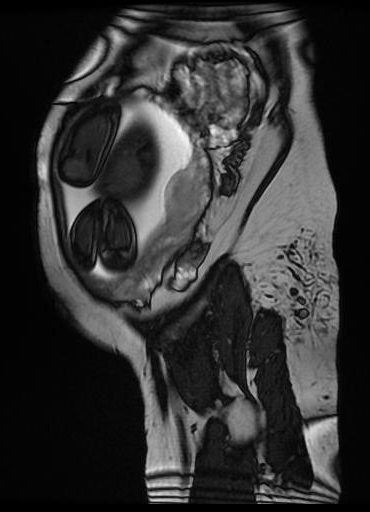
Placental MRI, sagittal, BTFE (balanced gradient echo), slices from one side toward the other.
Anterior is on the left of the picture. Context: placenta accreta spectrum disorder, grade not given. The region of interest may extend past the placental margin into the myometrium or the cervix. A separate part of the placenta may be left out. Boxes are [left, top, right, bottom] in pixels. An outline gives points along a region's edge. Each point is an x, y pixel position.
Image 1: placental region of interest, box [165, 153, 211, 236].
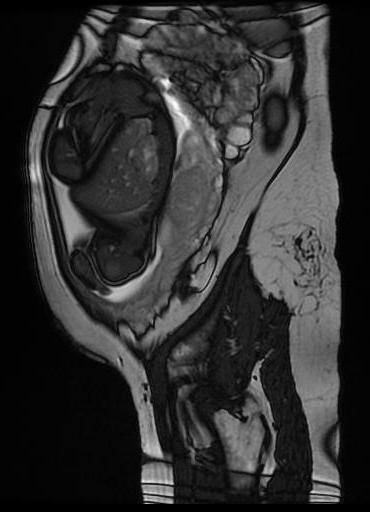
Image 2: region of interest, box [159, 118, 221, 265].
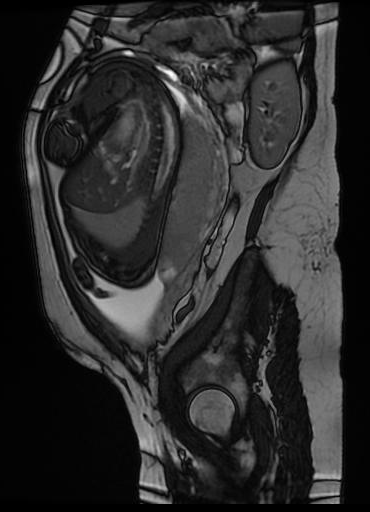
Image 3: region of interest, outline 194,95 207,104 223,139 227,199 214,232 202,247 195,277 172,310 159,319 165,292 159,271 161,243 180,168 183,112.
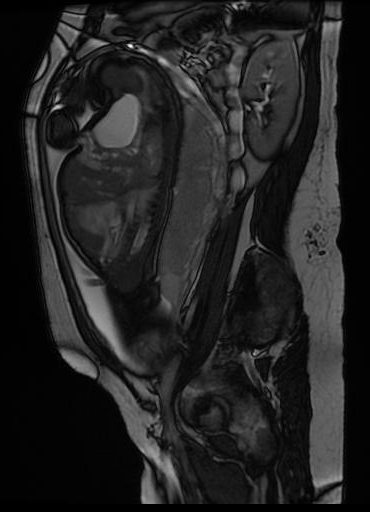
Image 4: region of interest, outline 197,87 224,130 225,186 208,243 174,314 160,300 157,267 181,165 184,100.
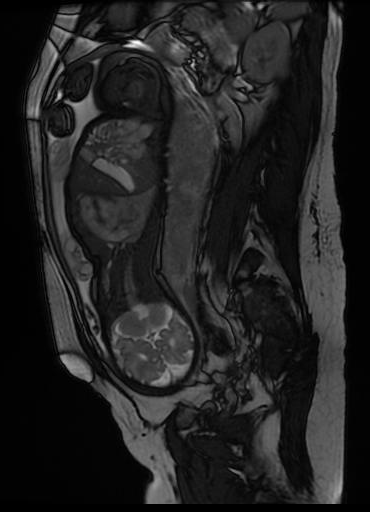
Image 5: region of interest, outline 186,65 196,87 209,102 219,153 201,224 199,307 204,327 201,361 198,361 200,340 195,323 163,270 171,136 178,88.
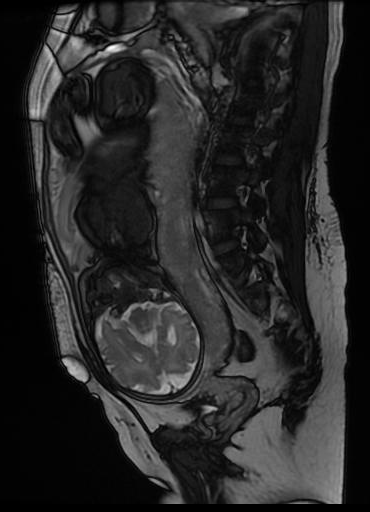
Image 6: region of interest, outline 169,77 187,85 204,110 205,134 195,178 191,226 202,259 229,314 234,341 228,359 216,371 213,380 190,396 200,375 204,345 194,308 180,283 160,261 152,112 156,86 160,80.
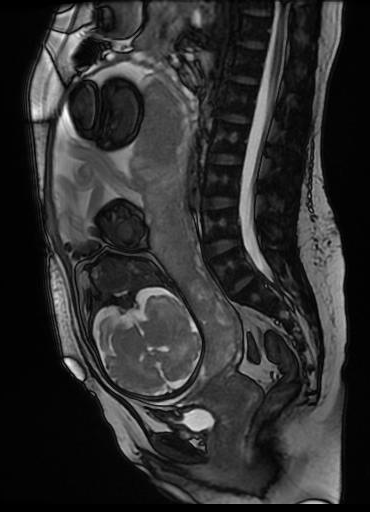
Image 7: region of interest, outline 156,71 168,71 197,99 186,194 211,279 235,304 243,324 243,352 237,370 260,389 259,403 248,416 229,422 210,410 178,402 202,380 206,347 202,325 153,246 134,175 133,150 143,125 151,75.
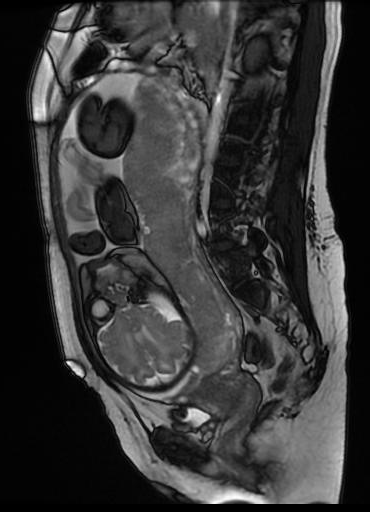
Image 8: region of interest, outline 154,75 196,100 202,124 198,239 236,306 241,365 254,380 242,410 225,417 172,397 186,383 197,328 183,298 146,257 146,228 123,173 126,144 138,129 138,89.
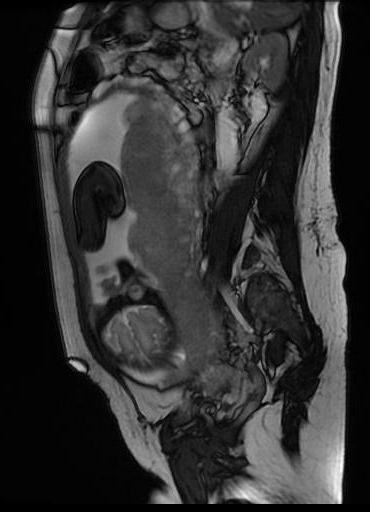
Image 9: region of interest, outline 163,90 191,127 203,211 195,257 220,314 216,356 190,380 158,387 183,362 182,346 159,282 131,247 135,211 126,186 126,139 129,106.
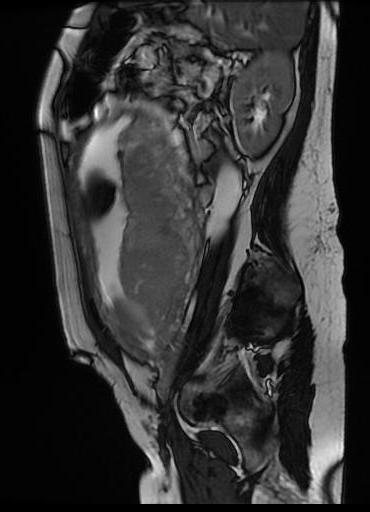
Image 10: region of interest, box [101, 106, 201, 361].